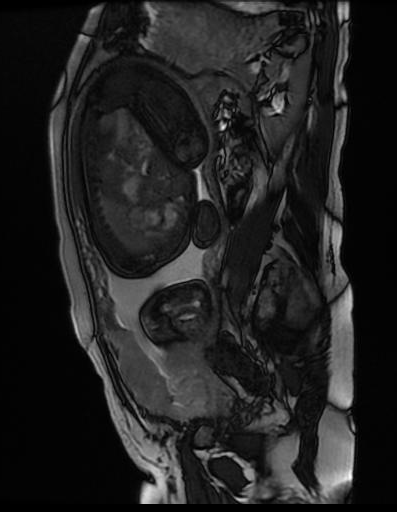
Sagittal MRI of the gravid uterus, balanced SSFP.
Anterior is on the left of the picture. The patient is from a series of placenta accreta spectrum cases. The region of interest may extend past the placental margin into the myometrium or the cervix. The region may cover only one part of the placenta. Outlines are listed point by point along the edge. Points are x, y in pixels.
Measurements: At its thickest the region of interest for placenta accreta measures about 25% of its long extent. It fills about 4% of the picture.
Region of interest for placenta accreta: outline (101, 293) (112, 300) (115, 321) (133, 333) (138, 350) (167, 379) (169, 392) (174, 394) (176, 388) (166, 367) (167, 352) (204, 344) (204, 359) (238, 398) (232, 414) (181, 421) (145, 411) (121, 377) (103, 334) (97, 314).